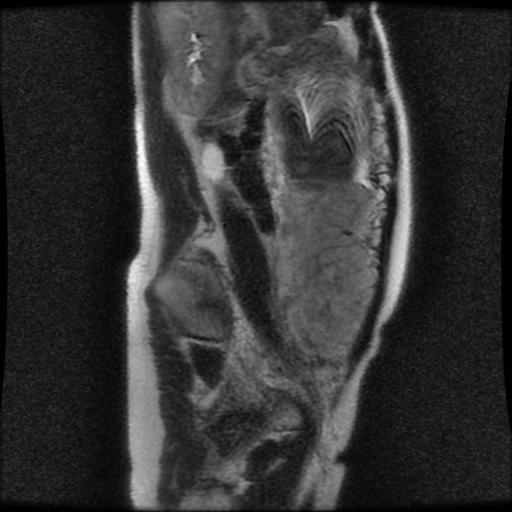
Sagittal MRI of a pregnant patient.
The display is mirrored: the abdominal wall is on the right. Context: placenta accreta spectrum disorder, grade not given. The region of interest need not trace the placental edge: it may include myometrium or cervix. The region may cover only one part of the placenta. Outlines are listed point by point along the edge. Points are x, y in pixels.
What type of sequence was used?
Single-shot fast spin echo.
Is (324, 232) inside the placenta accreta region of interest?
Yes, it is inside.
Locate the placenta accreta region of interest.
Placenta accreta region of interest: outline 301,180 277,182 272,197 279,283 292,333 336,364 369,310 384,196 368,195 361,184.